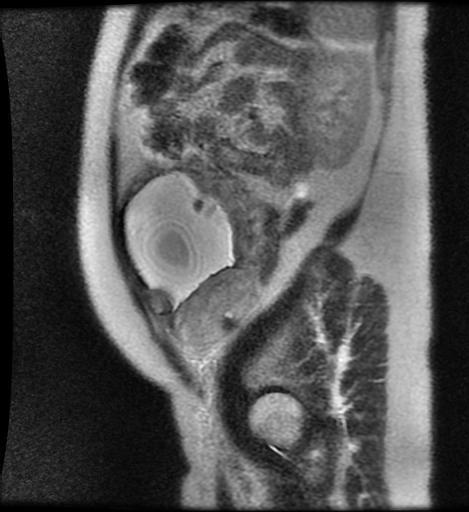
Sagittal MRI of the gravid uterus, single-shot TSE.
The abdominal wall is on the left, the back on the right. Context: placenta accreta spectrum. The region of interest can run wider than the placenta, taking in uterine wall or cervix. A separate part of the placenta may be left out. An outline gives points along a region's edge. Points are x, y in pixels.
Position of the placental region of interest: outline 228,264 247,275 255,296 242,320 229,332 215,343 186,354 149,294 159,290 171,319 213,273.
The region takes up about 2% of the picture's area.